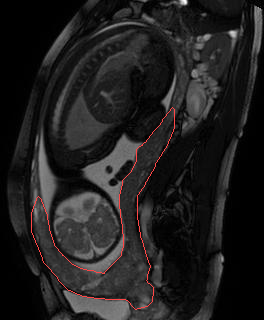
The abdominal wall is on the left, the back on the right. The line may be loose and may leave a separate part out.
MRI of the pelvis in pregnancy, sagittal plane, balanced steady-state free precession, with an outline drawn in.
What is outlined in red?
The placenta accreta region of interest. From top to bottom the region covers roughly 60% of the picture. It fills about 8% of the picture.